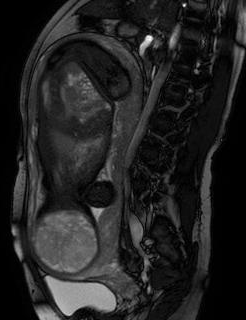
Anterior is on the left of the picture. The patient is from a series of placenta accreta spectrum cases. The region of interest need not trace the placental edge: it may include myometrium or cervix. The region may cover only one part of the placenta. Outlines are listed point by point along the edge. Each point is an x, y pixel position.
Sagittal MRI of the gravid uterus, balanced SSFP.
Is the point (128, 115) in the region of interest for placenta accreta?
Yes, it lies within the region.
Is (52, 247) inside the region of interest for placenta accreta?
No, it is outside.
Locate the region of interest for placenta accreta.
Region of interest for placenta accreta: outline 101,36 115,37 133,55 140,71 142,102 134,130 125,147 122,168 120,263 124,270 116,275 86,280 79,278 95,261 101,248 99,218 118,198 113,168 115,125 119,108 132,87 130,71 114,52 95,37.